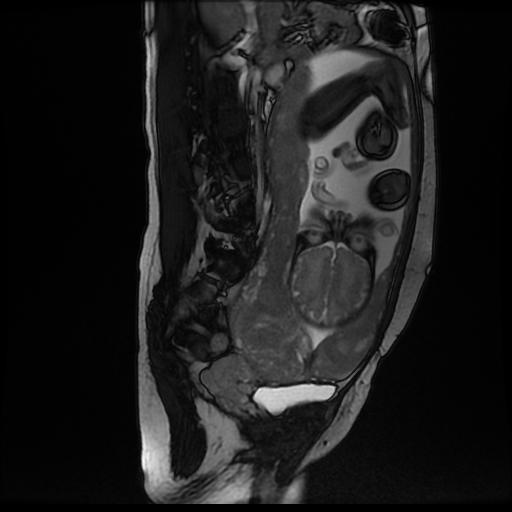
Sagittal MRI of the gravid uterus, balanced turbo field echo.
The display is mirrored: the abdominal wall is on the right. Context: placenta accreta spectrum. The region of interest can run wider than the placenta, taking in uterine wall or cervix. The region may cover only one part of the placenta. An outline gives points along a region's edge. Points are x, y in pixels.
The region of interest for placenta accreta spans about 65% of the picture's height. It fills about 7% of the picture.
Region of interest for placenta accreta: outline 303,70 288,81 268,121 267,162 274,207 262,249 233,308 229,353 203,372 202,380 209,390 226,397 256,385 346,376 373,342 390,295 392,269 383,276 368,309 315,349 309,347 285,302 284,272 306,179 305,146 293,125 304,95.